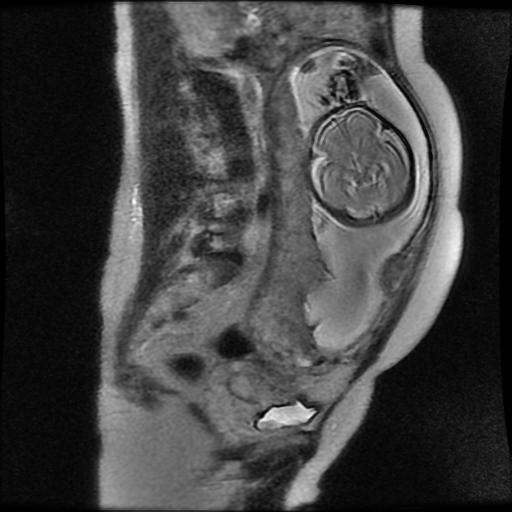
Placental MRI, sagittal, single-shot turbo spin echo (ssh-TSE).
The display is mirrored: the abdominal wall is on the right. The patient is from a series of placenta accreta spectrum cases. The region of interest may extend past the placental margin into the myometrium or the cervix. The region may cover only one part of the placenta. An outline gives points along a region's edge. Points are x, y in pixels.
The placental region of interest spans about 55% of the picture's height.
Placental region of interest: outline (284, 77) (271, 120) (275, 238) (247, 325) (252, 343) (266, 359) (306, 366) (345, 357) (348, 349) (327, 350) (313, 340) (305, 325) (305, 306) (322, 279) (322, 264) (298, 120).